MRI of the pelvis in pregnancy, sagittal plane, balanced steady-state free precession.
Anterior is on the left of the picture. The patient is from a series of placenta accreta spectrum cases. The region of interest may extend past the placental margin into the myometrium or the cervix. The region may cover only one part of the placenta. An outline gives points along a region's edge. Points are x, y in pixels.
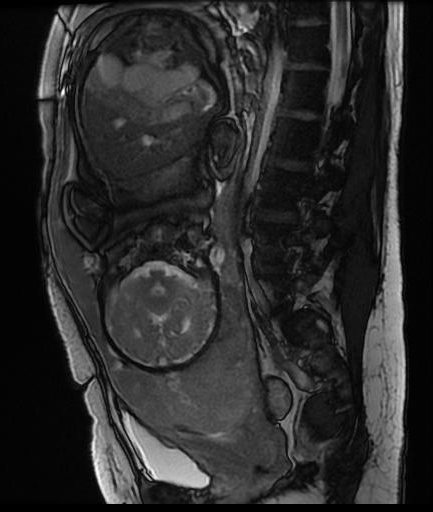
Placental region of interest: outline 228,181 235,188 231,244 251,352 261,399 276,431 273,464 230,479 163,441 124,403 106,374 95,337 80,313 53,243 54,200 80,245 111,357 126,370 160,374 182,368 204,353 222,322 224,300 215,215.
The region spans about 60% of the picture's height.